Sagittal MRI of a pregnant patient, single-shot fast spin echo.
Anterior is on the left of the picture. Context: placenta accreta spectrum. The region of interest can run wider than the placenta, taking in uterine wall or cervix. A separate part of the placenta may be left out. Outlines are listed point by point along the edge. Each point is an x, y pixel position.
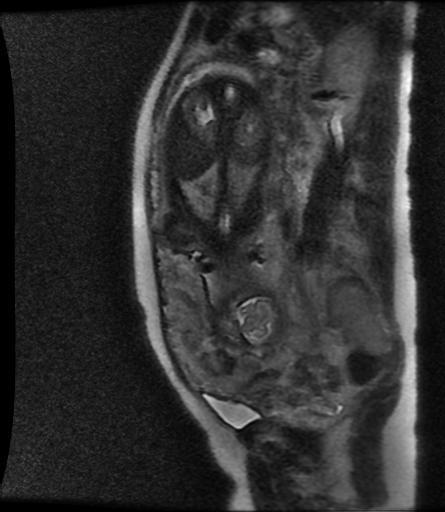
From top to bottom the placenta accreta region of interest covers roughly 35% of the picture.
Placenta accreta region of interest: outline 291,251 335,365 337,403 309,427 273,422 232,399 193,388 170,343 157,256 170,253 198,276 212,340 239,359 270,358 289,329 281,287.